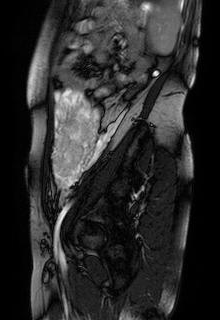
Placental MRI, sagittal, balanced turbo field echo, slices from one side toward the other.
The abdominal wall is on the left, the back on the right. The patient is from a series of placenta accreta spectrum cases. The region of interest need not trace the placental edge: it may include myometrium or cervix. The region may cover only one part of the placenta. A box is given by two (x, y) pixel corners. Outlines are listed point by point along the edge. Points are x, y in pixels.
Image 1: placental region of interest, box (52, 94)-(97, 189).
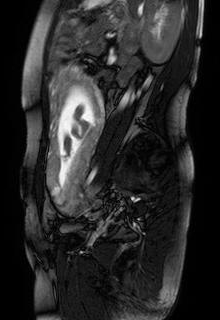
Image 2: region of interest, outline (94, 126) (99, 127) (101, 130) (90, 159) (90, 166) (83, 180) (85, 190) (84, 207) (72, 217) (64, 216) (56, 209) (46, 185) (50, 139) (54, 136) (56, 141) (56, 182) (61, 188) (78, 147).
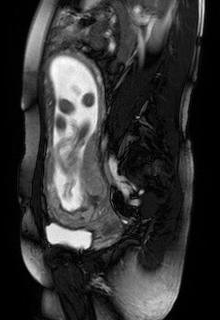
Image 3: region of interest, outline (96, 131) (100, 132) (100, 158) (109, 183) (109, 201) (120, 227) (117, 235) (100, 240) (83, 226) (73, 229) (49, 220) (43, 189) (44, 164) (53, 147) (53, 185) (60, 207) (69, 213) (80, 208) (83, 154).
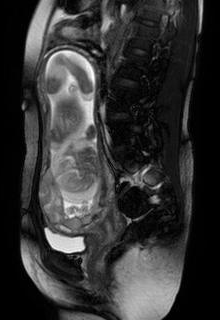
Image 4: region of interest, outline (103, 146) (114, 177) (116, 208) (123, 217) (123, 224) (114, 241) (101, 249) (91, 250) (86, 246) (85, 235) (71, 237) (58, 234) (48, 227) (40, 209) (39, 182) (43, 169) (48, 165) (65, 215) (69, 218) (82, 217) (90, 212) (94, 197) (100, 189) (98, 152).
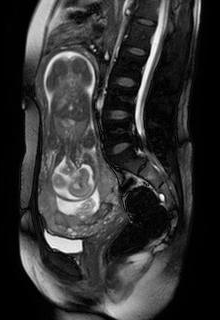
Image 5: region of interest, outline (99, 148) (102, 158) (116, 176) (126, 220) (125, 226) (110, 240) (102, 244) (89, 244) (84, 239) (63, 237) (49, 232) (38, 204) (37, 192) (41, 173) (44, 170) (54, 194) (57, 209) (64, 215) (74, 215) (86, 219) (97, 212) (99, 206).
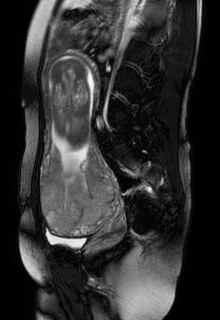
Image 6: region of interest, box (40, 142)-(124, 239).
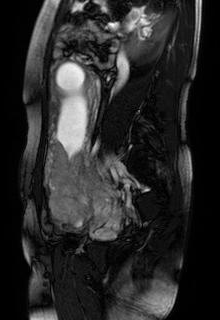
Image 7: region of interest, box (44, 135)-(111, 234).
The region is largest on image 6.